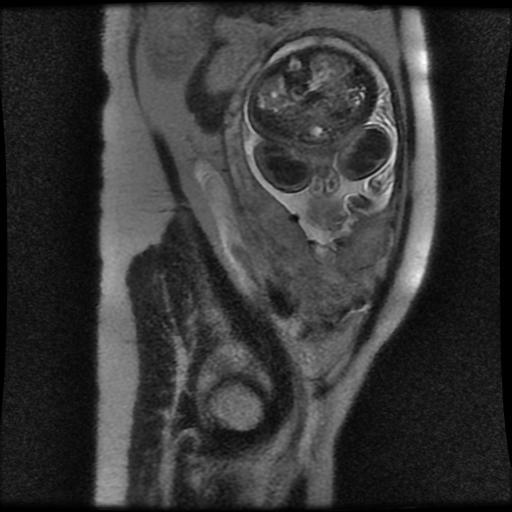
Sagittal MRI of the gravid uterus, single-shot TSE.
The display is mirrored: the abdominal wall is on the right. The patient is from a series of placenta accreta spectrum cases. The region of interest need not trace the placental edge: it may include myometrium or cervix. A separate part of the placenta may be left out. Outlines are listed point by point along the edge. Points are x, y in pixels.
Region of interest for placenta accreta: outline 236,104 226,148 239,215 255,253 284,284 299,318 326,327 371,301 386,272 398,210 363,220 335,253 316,257 298,222 248,176.
The region takes up about 5% of the picture's area. From top to bottom the region covers roughly 45% of the picture.